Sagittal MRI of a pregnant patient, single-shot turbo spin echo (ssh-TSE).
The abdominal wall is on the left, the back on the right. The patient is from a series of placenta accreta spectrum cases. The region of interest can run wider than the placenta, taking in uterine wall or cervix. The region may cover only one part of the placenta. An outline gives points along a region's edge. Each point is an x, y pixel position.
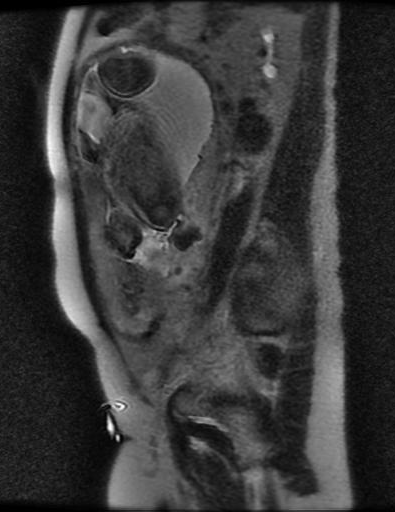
Placenta accreta region of interest: outline (227, 124) (233, 142) (226, 193) (207, 282) (193, 323) (179, 346) (140, 345) (116, 329) (101, 301) (88, 261) (77, 173) (84, 169) (102, 189) (101, 240) (107, 253) (115, 257) (113, 286) (123, 310) (140, 321) (153, 320) (165, 304) (170, 280) (168, 244) (185, 218) (185, 186) (199, 164) (205, 143).
The region spans about 45% of the picture's height. It takes up about 6% of the picture's area.